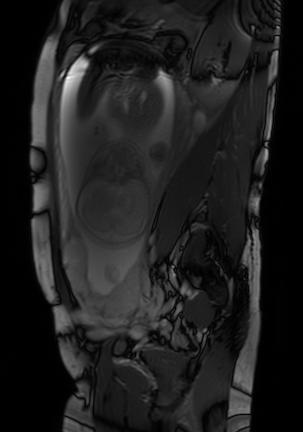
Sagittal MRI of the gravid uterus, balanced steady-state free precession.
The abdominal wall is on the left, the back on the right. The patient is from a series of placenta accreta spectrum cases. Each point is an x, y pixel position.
Position of the fetal trunk: (134, 134).
Position of the paraspinal muscle: (232, 200).
Position of the fetal brain: (96, 202).
Position of the placenta: (74, 240) and (114, 306).
Position of the hip bone: (210, 256).
Position of the gluteal muscle: (217, 357).
Position of the femoral head: (134, 385).